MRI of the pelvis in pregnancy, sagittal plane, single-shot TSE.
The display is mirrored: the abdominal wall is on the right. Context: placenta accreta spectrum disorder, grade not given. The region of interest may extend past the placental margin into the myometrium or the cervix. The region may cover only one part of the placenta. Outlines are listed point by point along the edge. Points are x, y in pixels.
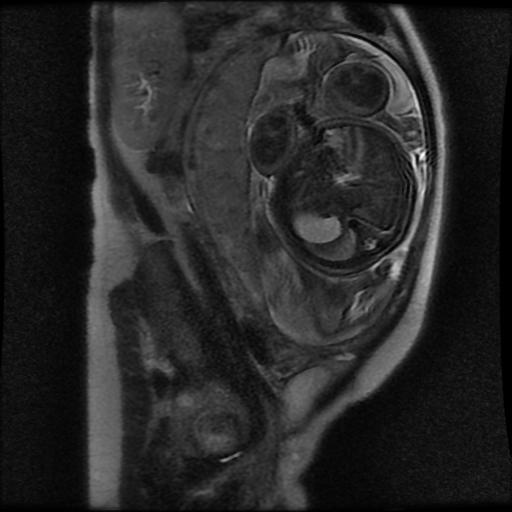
Placental region of interest: outline 276,33 245,43 217,65 199,92 185,145 190,192 206,238 244,311 261,330 275,360 275,378 285,378 327,359 308,346 288,341 273,325 265,311 248,240 243,149 246,112 262,61 279,45.
The region fills about 6% of the picture.